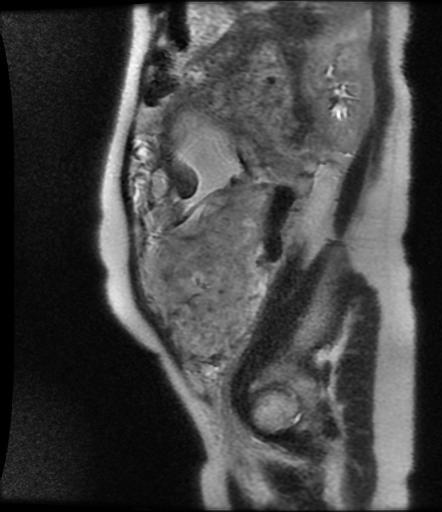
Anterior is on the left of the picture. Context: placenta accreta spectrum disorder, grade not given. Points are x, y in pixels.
Sagittal MRI of a pregnant patient, single-shot turbo spin echo (ssh-TSE).
Position of the amniotic fluid: (204, 152).
Position of the subcutaneous fat: (376, 233) and (393, 454).
Position of the placenta: (169, 275).
Position of the gluteal muscle: (355, 378).
Position of the hip or thigh muscle: (285, 480).